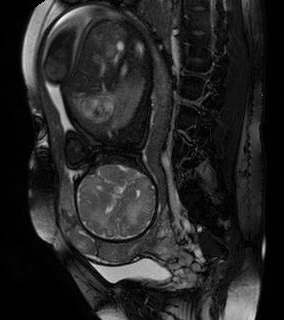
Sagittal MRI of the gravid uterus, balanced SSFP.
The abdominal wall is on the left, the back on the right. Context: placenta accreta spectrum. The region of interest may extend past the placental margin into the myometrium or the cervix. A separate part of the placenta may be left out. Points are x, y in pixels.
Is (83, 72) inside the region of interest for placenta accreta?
No.
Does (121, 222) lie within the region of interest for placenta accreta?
No, it is outside.